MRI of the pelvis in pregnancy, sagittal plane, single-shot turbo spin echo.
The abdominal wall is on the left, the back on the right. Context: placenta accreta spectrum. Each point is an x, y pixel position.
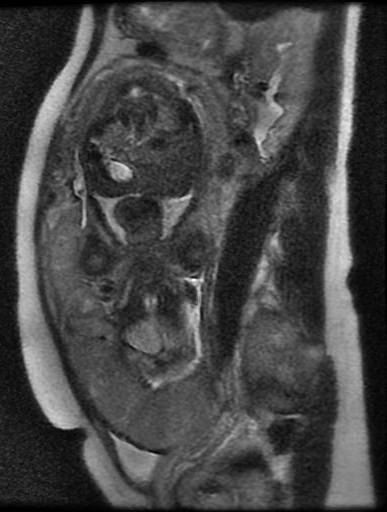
Position of the paraspinal muscle: (310, 179) and (303, 237).
Position of the iliopsoas muscle: (243, 245) and (225, 331).
Position of the placenta: (60, 264) and (76, 344).
Position of the gluteal muscle: (311, 447).